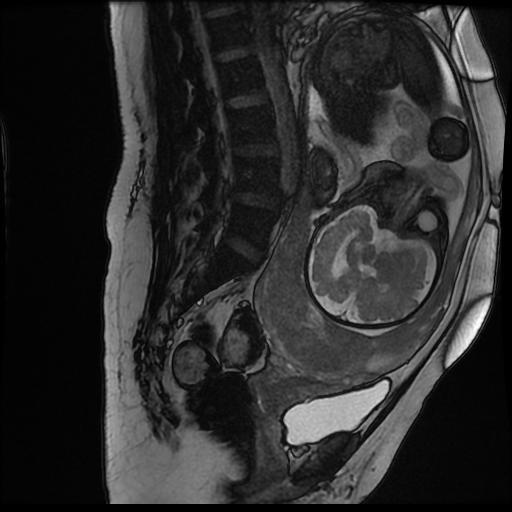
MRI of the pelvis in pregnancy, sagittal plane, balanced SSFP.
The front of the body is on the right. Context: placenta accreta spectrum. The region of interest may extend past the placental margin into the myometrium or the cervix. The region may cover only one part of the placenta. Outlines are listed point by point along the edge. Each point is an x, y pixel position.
Region of interest for placenta accreta: outline 475,153 458,233 441,283 410,324 372,338 358,337 322,318 314,305 304,267 307,211 298,195 258,281 255,303 265,363 249,379 257,398 276,417 298,402 339,393 387,371 422,346 447,305 470,239 480,186.
From top to bottom the region covers roughly 50% of the picture.